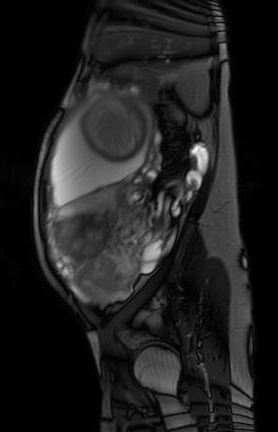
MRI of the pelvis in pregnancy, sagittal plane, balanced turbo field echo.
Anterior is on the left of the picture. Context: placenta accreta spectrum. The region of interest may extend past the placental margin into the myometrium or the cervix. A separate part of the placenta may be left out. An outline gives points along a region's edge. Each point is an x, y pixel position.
Position of the placenta accreta region of interest: outline 123,184 132,184 143,197 139,274 124,301 100,308 78,299 54,268 46,241 48,222 59,207.
The region takes up about 8% of the picture's area.